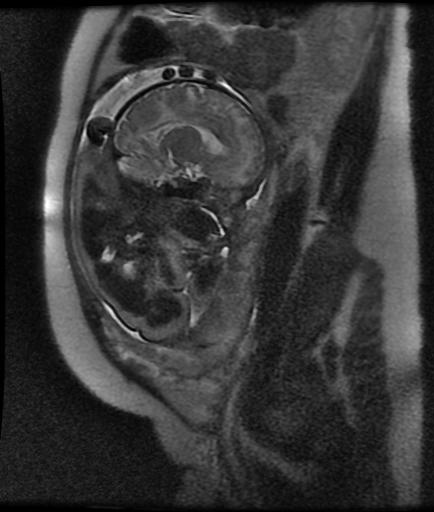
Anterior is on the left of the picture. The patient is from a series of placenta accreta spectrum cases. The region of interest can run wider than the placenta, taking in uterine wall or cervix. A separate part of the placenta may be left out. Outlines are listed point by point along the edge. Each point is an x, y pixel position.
MRI of the pelvis in pregnancy, sagittal plane, single-shot TSE.
Placenta accreta region of interest: outline 278,167 260,284 229,366 201,390 160,385 132,370 101,331 100,319 131,342 167,344 194,330 225,279 247,213.
The region fills about 5% of the picture.